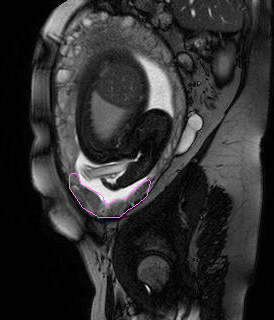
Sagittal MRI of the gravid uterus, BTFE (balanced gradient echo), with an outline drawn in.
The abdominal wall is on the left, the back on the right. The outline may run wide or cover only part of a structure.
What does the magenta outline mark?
The region of interest for placenta accreta. It spans about 10% of the picture's height. It fills about 1% of the picture.